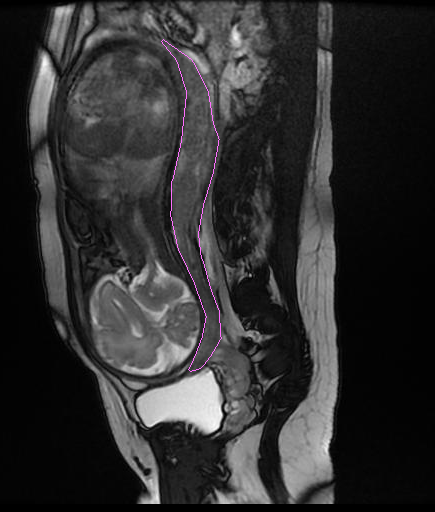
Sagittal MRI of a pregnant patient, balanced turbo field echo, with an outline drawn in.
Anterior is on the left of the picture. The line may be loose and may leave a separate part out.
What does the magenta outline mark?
The region of interest for placenta accreta. At its thickest the region measures about 10% of its long extent.